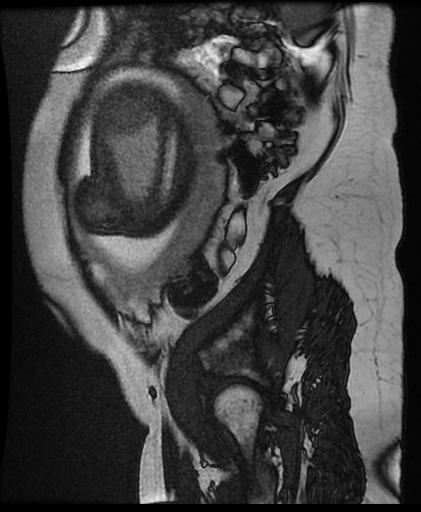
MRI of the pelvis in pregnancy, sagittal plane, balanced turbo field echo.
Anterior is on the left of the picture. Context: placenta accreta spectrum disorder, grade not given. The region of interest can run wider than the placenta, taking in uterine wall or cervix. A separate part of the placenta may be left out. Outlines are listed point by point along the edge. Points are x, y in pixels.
Measurements: From top to bottom the region of interest for placenta accreta covers roughly 45% of the picture. It fills about 3% of the picture.
Region of interest for placenta accreta: outline (189, 85) (207, 101) (212, 113) (214, 151) (223, 181) (220, 199) (213, 217) (183, 260) (181, 271) (163, 279) (158, 294) (152, 299) (139, 305) (125, 305) (107, 292) (95, 275) (77, 225) (104, 260) (137, 270) (160, 261) (185, 215) (198, 163) (198, 135) (188, 109).